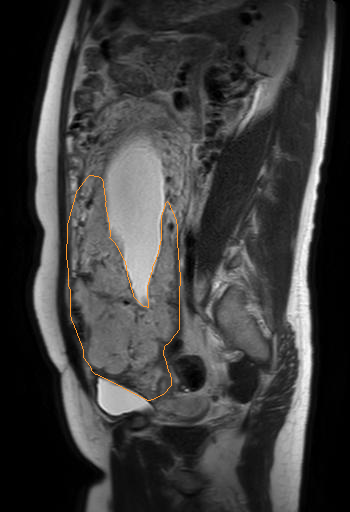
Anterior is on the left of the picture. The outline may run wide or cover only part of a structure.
Sagittal MRI of the gravid uterus, single-shot TSE, with an outline drawn in.
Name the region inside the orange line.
The placenta accreta region of interest. It spans about 45% of the picture's height.